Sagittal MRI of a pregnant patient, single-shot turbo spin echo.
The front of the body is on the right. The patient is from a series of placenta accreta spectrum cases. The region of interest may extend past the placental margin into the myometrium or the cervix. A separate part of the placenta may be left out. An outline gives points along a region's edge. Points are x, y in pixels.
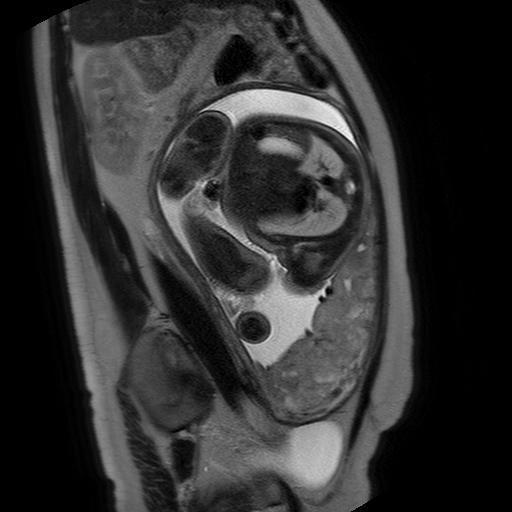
Measurements: At its thickest the region of interest for placenta accreta measures about 30% of its long extent. It spans about 45% of the picture's height.
Position of the region of interest for placenta accreta: outline 375,204 364,241 322,301 314,333 295,342 268,369 250,360 270,410 286,425 312,423 339,407 357,386 373,349 382,310 382,243.